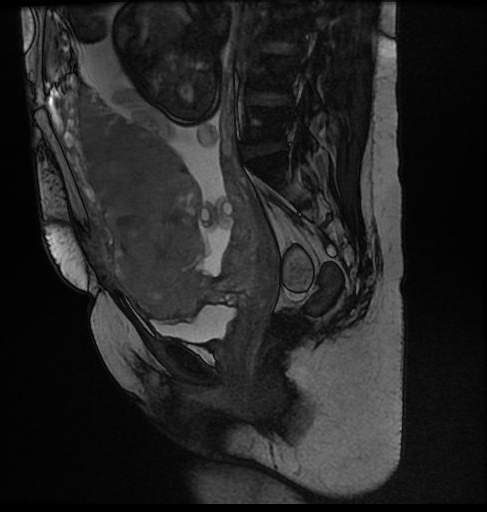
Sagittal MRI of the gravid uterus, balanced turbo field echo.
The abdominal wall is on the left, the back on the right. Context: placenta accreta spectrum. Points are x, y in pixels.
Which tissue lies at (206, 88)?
Fetal brain.
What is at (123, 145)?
Placenta.
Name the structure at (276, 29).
Maternal vertebral body.